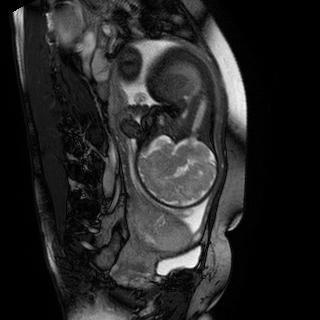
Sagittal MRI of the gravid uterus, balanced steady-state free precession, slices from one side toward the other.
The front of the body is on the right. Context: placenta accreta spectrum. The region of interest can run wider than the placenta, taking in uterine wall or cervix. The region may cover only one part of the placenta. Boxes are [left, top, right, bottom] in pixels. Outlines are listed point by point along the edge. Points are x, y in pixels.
Image 1: placental region of interest, outline 123,167 129,236 140,246 158,253 173,253 195,246 186,225 173,213 143,199 132,186.
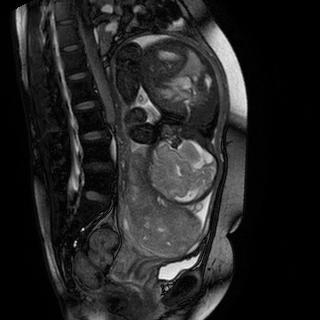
Image 2: region of interest, outline 123,148 118,151 116,175 121,241 107,274 124,285 144,286 157,267 197,249 200,230 191,213 167,208 152,196 142,176 144,153.
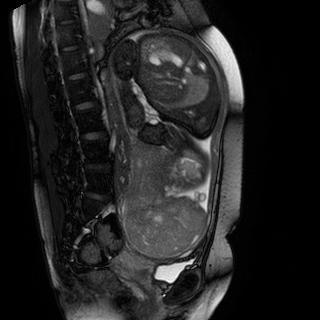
Image 3: region of interest, outline 115,119 115,205 126,244 157,263 189,255 207,228 208,216 185,198 170,202 163,195 160,176 171,153 141,144.
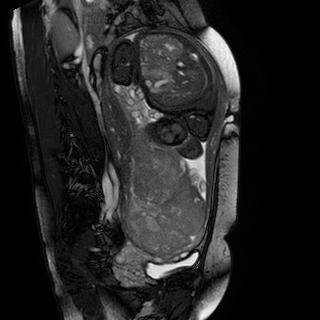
Image 4: region of interest, outline 114,114 104,117 104,121 118,171 126,234 155,259 181,260 204,236 208,206 186,180 185,165 172,150 146,140 133,123.
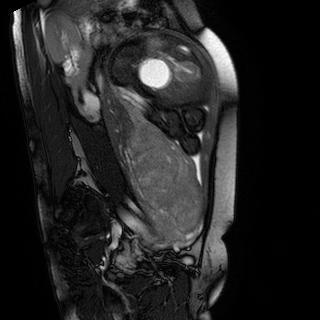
Image 5: region of interest, outline 112,94 106,94 102,103 120,166 154,236 171,247 182,247 196,239 203,216 193,162 133,103.
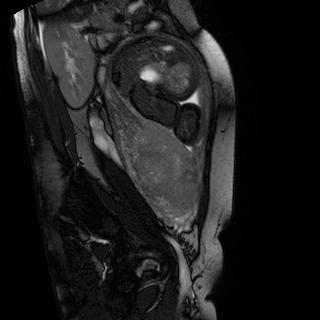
Image 6: region of interest, box [119, 122, 201, 231].